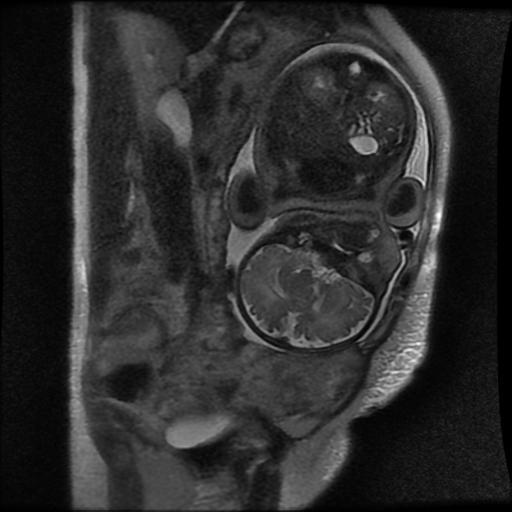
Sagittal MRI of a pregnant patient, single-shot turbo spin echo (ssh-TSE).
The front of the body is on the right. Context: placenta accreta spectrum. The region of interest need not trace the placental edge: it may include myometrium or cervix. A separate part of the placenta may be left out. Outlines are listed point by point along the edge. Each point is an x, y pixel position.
{"placental region of interest": "outline 221,288 190,318 180,345 204,405 231,412 253,407 278,416 325,414 356,382 364,354 358,344 335,356 261,348 234,323"}
The region spans about 25% of the picture's height.